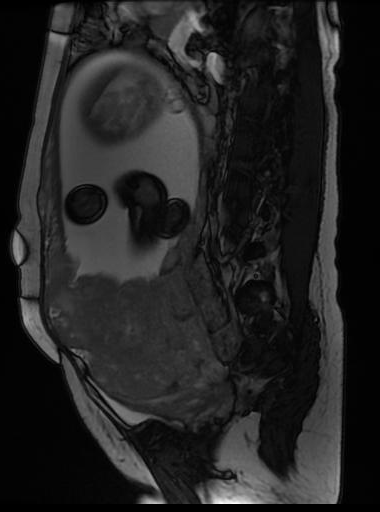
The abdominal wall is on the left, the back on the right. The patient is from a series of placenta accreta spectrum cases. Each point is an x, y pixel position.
Placental MRI, sagittal, balanced SSFP.
Amniotic fluid: (174, 141) and (80, 163).
Fetal limb: (153, 222).
Paraspinal muscle: (296, 279).
Placenta: (136, 296) and (126, 375).
Gluteal muscle: (292, 355).